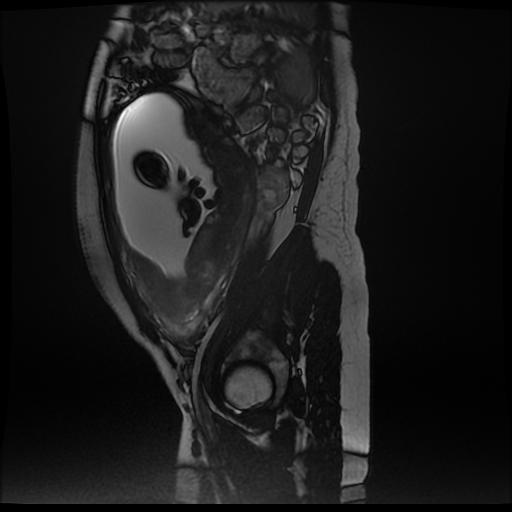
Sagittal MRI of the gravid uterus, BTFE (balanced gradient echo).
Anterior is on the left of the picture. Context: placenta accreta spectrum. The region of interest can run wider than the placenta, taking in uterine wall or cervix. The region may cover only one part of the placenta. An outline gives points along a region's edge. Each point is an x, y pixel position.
Measurements: The placental region of interest is at most about 25% as thick as it is long. It takes up about 5% of the picture's area.
Placental region of interest: outline (195, 103) (203, 103) (241, 149) (253, 192) (228, 285) (196, 345) (170, 338) (148, 317) (121, 263) (121, 247) (126, 243) (169, 280) (187, 281) (186, 266) (198, 231) (211, 213) (219, 210) (220, 202) (218, 172) (187, 126) (188, 108).